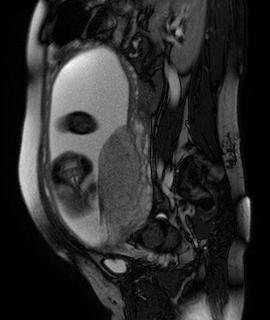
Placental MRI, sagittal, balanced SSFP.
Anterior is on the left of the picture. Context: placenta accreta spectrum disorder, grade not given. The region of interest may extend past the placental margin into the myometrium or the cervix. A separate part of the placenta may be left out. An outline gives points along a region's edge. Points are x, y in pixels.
Position of the placenta accreta region of interest: outline 126,128 150,128 151,215 139,230 105,252 98,249 109,238 99,180 100,152 113,134.
At its thickest the region measures about 40% of its long extent.